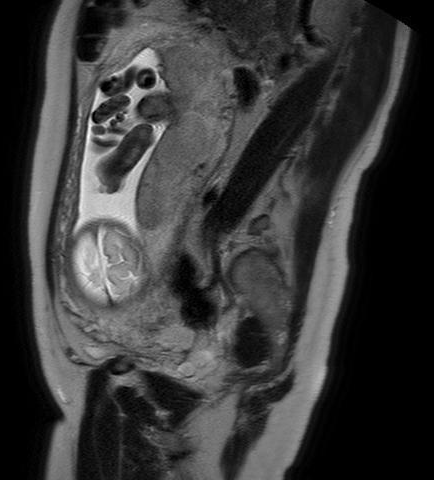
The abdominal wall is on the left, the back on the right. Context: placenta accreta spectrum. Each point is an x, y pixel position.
Sagittal MRI of a pregnant patient, single-shot TSE.
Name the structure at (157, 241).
Placenta.
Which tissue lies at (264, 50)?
Maternal bowel.
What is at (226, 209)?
Iliopsoas muscle.
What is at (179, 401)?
Hip or thigh muscle.
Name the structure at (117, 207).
Amniotic fluid.